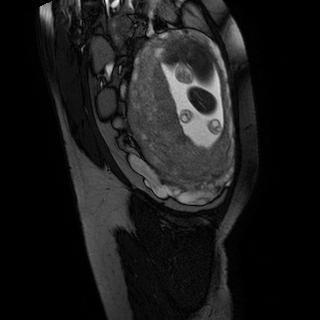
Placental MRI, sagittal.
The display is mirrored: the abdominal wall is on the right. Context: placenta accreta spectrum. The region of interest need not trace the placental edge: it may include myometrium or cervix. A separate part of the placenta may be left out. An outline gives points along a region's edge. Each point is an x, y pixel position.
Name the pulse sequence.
Balanced turbo field echo.
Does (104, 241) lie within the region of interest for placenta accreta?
No.
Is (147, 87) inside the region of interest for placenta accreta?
Yes, it is inside.
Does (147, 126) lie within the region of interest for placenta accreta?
Yes.
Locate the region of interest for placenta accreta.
Region of interest for placenta accreta: outline (148, 41) (141, 46) (131, 73) (127, 94) (130, 131) (147, 164) (164, 182) (182, 190) (205, 187) (226, 168) (226, 128) (210, 150) (186, 137).